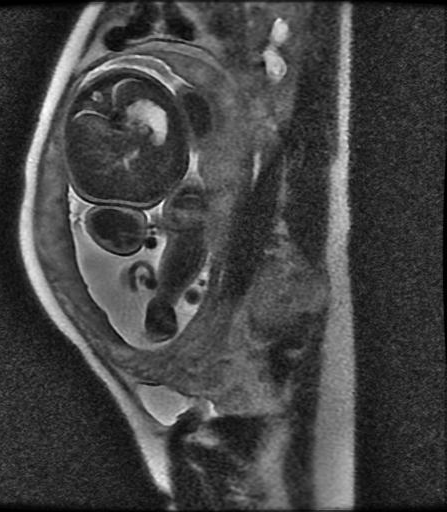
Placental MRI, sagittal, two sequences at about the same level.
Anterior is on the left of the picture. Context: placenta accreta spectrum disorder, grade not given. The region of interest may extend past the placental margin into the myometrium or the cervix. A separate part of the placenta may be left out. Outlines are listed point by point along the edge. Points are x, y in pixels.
Image 1, single-shot turbo spin echo: placental region of interest, outline (152, 38) (209, 54) (237, 78) (253, 115) (246, 195) (222, 277) (217, 324) (204, 355) (180, 381) (151, 380) (106, 357) (56, 292) (39, 241) (42, 163) (55, 136) (57, 158) (65, 175) (72, 255) (83, 283) (119, 340) (147, 353) (163, 349) (187, 326) (207, 295) (218, 225) (213, 189) (201, 159) (224, 127) (222, 115) (203, 89) (186, 81) (155, 53).
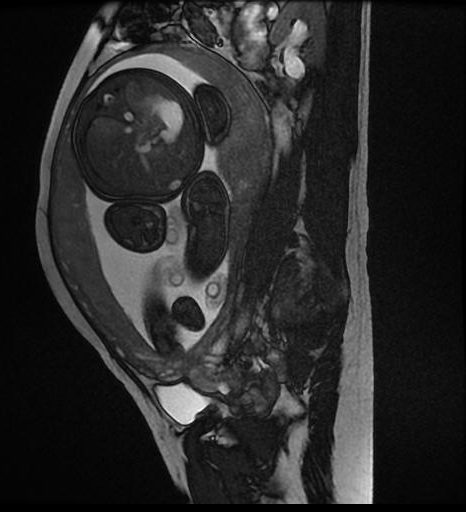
Image 2, BTFE (balanced gradient echo): region of interest, outline (175, 44) (220, 57) (248, 81) (268, 112) (271, 151) (260, 201) (243, 246) (217, 374) (166, 381) (126, 361) (82, 308) (58, 263) (50, 205) (61, 139) (79, 95) (88, 87) (76, 111) (70, 144) (89, 232) (106, 284) (133, 328) (162, 356) (181, 358) (207, 334) (226, 296) (231, 200) (218, 151) (233, 115) (230, 101) (211, 79) (164, 53).